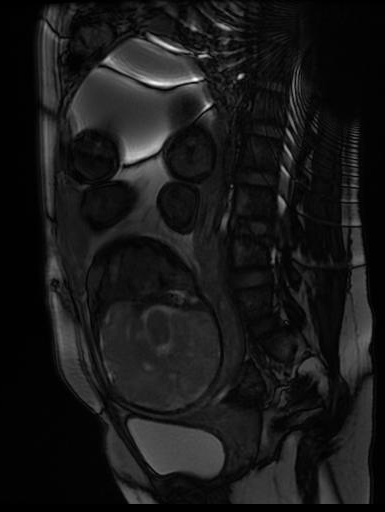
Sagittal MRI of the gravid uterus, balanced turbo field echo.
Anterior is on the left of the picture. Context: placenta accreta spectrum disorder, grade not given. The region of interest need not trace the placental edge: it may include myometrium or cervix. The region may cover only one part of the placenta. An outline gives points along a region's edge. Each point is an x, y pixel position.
Region of interest for placenta accreta: outline 227,133 233,136 220,199 220,210 230,293 240,334 240,361 222,390 206,409 204,406 212,400 227,357 222,323 214,294 198,267 193,236 222,140.
The region spans about 55% of the picture's height. At its thickest the region measures about 10% of its long extent.